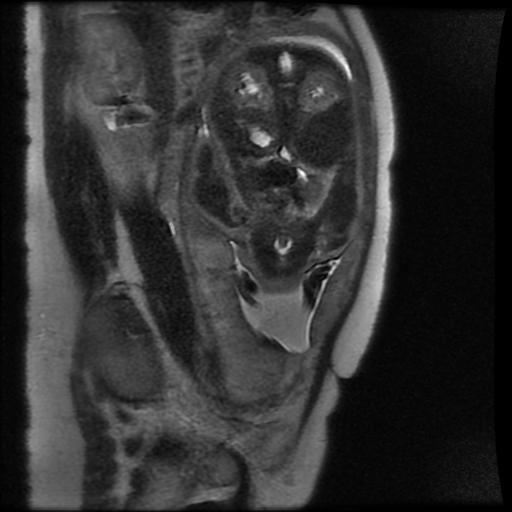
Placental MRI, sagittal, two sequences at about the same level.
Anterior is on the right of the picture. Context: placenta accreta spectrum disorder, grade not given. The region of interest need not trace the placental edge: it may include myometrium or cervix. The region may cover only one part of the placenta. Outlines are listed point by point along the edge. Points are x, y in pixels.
Image 1, single-shot fast spin echo: placental region of interest, outline 184,201 186,247 197,277 199,311 213,363 244,411 282,404 308,370 347,297 357,272 361,238 330,280 312,324 308,349 290,357 274,352 242,323 228,248.
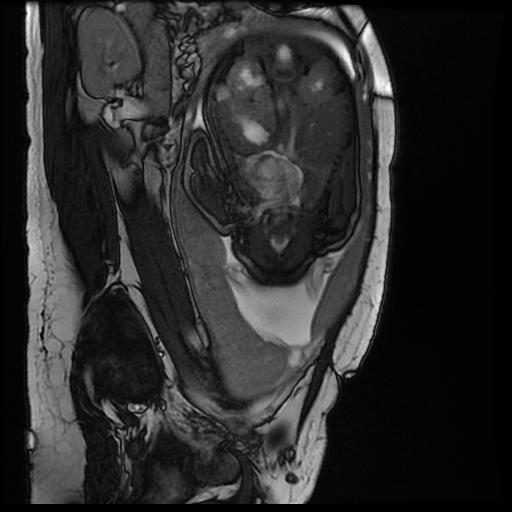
Image 2, balanced steady-state free precession: region of interest, outline 174,179 184,263 210,329 226,385 241,398 293,381 312,359 326,332 351,303 367,237 370,207 327,284 313,340 283,350 267,350 246,326 226,287 225,254 218,238 192,212.